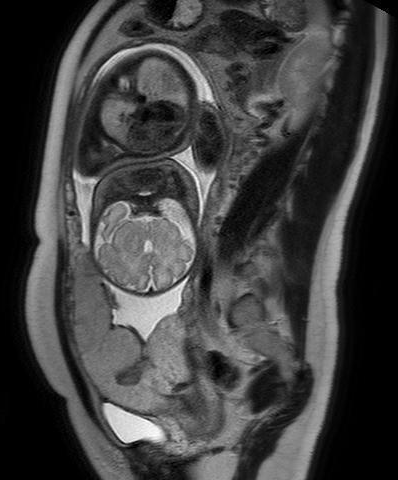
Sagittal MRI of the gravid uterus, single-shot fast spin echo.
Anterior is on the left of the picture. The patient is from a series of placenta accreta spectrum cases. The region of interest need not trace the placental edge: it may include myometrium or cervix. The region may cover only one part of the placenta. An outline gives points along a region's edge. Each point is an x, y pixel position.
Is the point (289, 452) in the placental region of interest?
No, it lies outside the region.
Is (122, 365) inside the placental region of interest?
Yes, it is inside.
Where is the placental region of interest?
Placental region of interest: outline (79, 245) (96, 270) (111, 325) (126, 329) (143, 346) (157, 324) (178, 314) (187, 283) (193, 282) (195, 325) (220, 407) (212, 429) (188, 433) (168, 416) (142, 415) (98, 395) (74, 341) (68, 274).